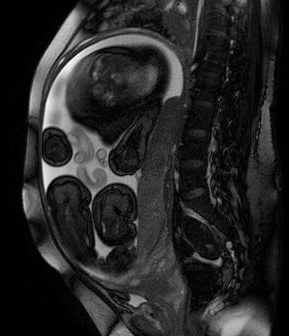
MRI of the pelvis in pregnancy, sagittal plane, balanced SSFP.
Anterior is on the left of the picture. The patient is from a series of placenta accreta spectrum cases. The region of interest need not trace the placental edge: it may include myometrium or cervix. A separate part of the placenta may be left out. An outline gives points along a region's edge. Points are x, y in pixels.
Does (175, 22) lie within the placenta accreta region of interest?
No, it is outside.
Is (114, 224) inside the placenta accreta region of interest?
No.
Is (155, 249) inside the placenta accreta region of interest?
Yes.
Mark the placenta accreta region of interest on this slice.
Placenta accreta region of interest: outline 173,98 183,98 183,104 171,183 171,242 185,284 183,299 175,307 122,285 133,276 138,262 139,184 150,140 162,108.